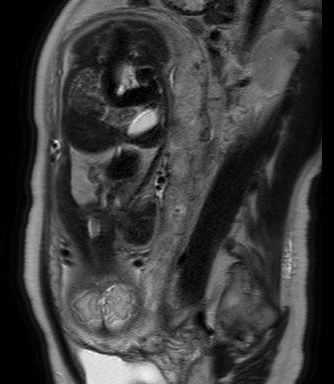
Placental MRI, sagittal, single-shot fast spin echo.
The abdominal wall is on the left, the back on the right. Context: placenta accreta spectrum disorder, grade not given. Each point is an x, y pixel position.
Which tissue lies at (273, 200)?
Paraspinal muscle.
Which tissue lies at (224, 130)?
Maternal bowel.
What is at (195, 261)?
Iliopsoas muscle.
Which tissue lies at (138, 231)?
Fetal limb.
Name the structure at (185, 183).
Placenta.